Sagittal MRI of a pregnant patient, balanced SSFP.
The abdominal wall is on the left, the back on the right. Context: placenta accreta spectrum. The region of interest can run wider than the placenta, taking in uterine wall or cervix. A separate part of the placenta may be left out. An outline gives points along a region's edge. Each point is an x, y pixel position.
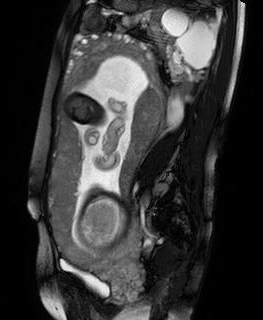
Placental region of interest: outline 84,51 98,59 96,71 70,87 61,104 76,129 80,143 69,237 97,260 114,255 119,250 132,223 133,206 123,191 121,178 132,143 133,105 148,85 154,86 164,96 167,105 164,125 143,152 130,181 131,198 138,217 141,260 139,276 130,286 111,284 67,262 51,230 48,183 56,135 57,103 68,58.
The region spans about 75% of the picture's height. It fills about 11% of the picture.